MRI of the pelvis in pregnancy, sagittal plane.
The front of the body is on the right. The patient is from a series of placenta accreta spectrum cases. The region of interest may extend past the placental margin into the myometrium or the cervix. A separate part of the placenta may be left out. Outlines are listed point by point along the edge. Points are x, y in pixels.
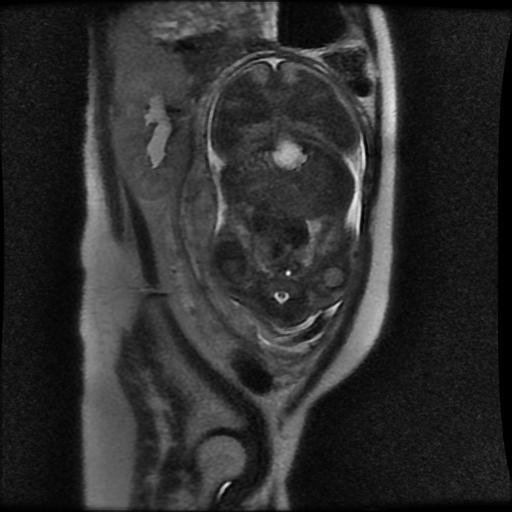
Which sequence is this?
Single-shot turbo spin echo (ssh-TSE).
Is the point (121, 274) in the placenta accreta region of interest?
No, it lies outside the region.
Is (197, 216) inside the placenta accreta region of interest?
Yes, it is inside.
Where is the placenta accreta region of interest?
Placenta accreta region of interest: outline 210,81 196,104 189,171 180,198 179,232 209,303 231,331 262,350 249,320 232,305 209,270 215,190 204,152 203,123 210,102.